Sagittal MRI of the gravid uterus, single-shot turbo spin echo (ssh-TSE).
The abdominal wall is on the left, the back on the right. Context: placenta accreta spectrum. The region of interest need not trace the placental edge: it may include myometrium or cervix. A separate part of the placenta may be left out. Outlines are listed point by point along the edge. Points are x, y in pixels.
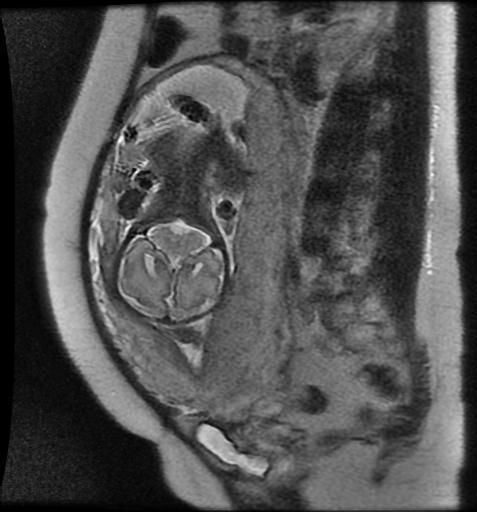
- The placental region of interest fills about 12% of the picture.
- It spans about 70% of the picture's height.
Placental region of interest: outline 266,85 282,93 294,158 290,353 280,402 263,419 290,428 298,444 289,454 261,456 237,448 211,422 168,403 139,379 97,314 90,251 113,143 114,296 200,373 208,323 231,281 247,198 245,117 255,91.